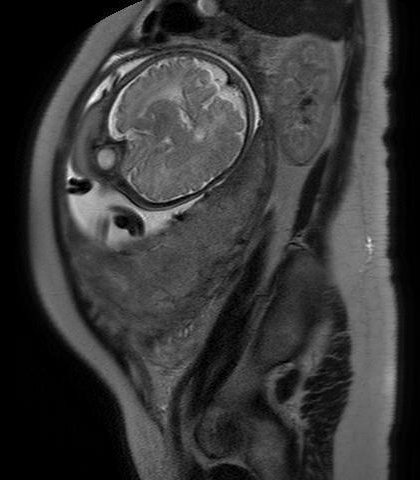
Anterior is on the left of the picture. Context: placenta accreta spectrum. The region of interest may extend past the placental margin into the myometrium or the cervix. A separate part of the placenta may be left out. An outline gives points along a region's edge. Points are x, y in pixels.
Placental MRI, sagittal, single-shot TSE.
The placental region of interest spans about 45% of the picture's height. It is at most about 40% as thick as it is long.
Placental region of interest: outline 268,119 274,140 271,181 228,278 191,319 157,343 113,328 82,297 61,230 75,226 91,241 120,249 175,223 246,161.